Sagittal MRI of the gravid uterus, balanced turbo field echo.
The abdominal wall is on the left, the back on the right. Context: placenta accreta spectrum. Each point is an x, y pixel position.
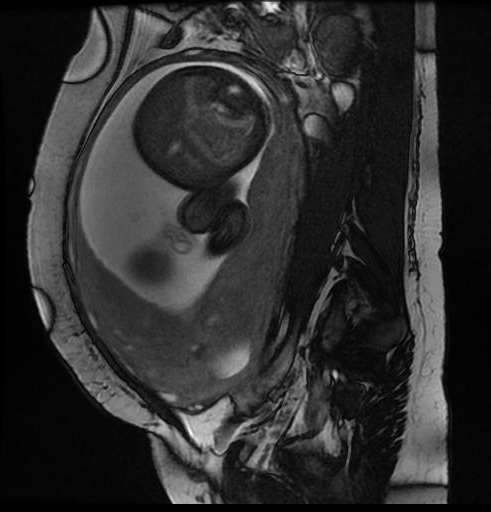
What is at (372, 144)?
Paraspinal muscle.
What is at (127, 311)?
Placenta.
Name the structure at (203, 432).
Maternal bladder.
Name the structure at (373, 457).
Gluteal muscle.
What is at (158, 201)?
Amniotic fluid.